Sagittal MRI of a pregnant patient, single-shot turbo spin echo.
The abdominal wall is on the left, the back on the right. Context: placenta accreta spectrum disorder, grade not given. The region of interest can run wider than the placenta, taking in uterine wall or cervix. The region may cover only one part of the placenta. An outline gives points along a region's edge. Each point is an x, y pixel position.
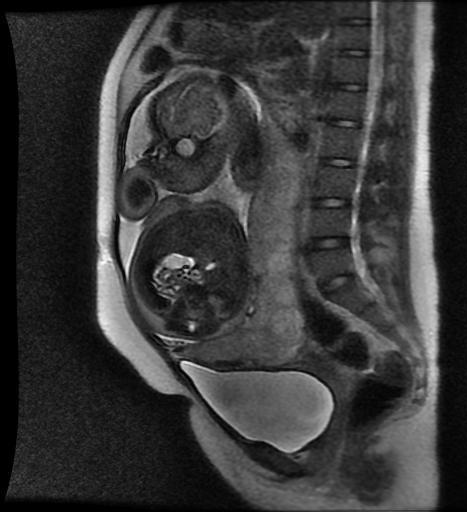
The placenta accreta region of interest is at most about 20% as thick as it is long.
Placenta accreta region of interest: outline 266,107 296,152 300,169 293,244 303,328 327,354 356,373 353,391 341,393 296,369 222,368 179,353 176,347 240,332 249,317 258,281 249,248 249,214 265,171.